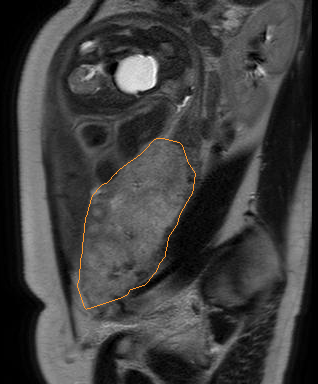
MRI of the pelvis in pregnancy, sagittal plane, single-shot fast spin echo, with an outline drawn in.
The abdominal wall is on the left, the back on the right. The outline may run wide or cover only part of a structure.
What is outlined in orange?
The placenta accreta region of interest. From top to bottom the region covers roughly 45% of the picture.